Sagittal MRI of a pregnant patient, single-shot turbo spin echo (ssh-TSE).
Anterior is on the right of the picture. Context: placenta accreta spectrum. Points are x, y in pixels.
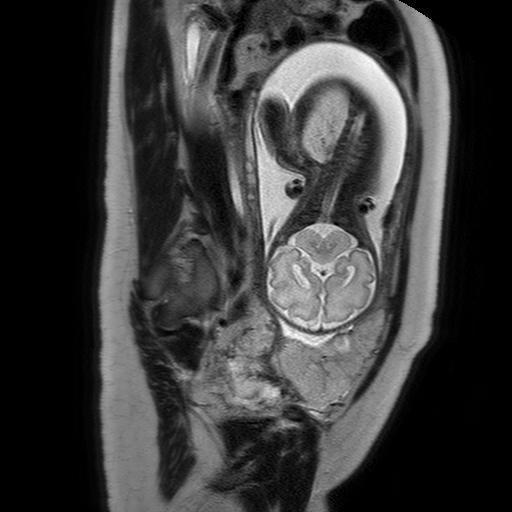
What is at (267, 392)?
Placenta.
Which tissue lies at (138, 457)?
Subcutaneous fat.
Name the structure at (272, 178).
Amniotic fluid.
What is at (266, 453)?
Hip or thigh muscle.
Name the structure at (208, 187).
Iliopsoas muscle.